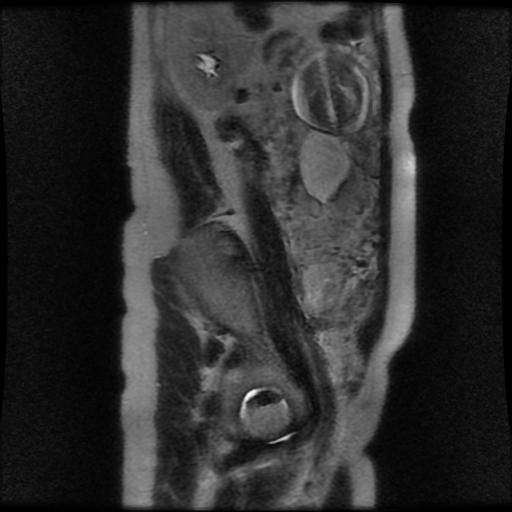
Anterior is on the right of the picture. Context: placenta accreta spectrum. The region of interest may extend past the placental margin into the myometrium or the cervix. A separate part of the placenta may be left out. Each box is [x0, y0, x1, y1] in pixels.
Placental MRI, sagittal, single-shot turbo spin echo.
The region of interest for placenta accreta takes up about 6% of the picture's area. It spans about 40% of the picture's height.
Position of the region of interest for placenta accreta: box [260, 115, 379, 330].